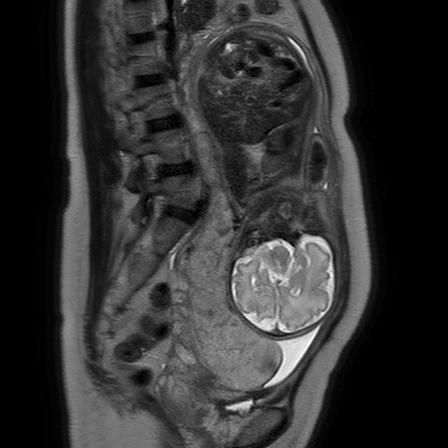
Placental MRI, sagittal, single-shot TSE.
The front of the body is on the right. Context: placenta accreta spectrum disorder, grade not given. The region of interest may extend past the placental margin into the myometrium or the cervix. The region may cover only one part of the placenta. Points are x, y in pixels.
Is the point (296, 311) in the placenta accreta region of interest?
No, it is outside.
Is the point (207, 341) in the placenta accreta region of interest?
Yes, it lies within the region.
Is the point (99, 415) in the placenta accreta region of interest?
No, it lies outside the region.